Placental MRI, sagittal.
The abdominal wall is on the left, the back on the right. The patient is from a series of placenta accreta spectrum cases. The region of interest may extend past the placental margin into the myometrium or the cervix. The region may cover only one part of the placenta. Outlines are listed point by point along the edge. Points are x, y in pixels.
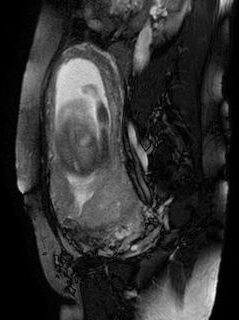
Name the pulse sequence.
BTFE (balanced gradient echo).
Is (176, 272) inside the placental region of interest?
No, it is outside.
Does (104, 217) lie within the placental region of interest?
Yes, it is inside.
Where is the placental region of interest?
Placental region of interest: outline (111, 148) (145, 205) (144, 234) (120, 249) (107, 239) (88, 242) (65, 234) (54, 218) (48, 189) (48, 157) (65, 175) (79, 216) (93, 193) (95, 177) (111, 164).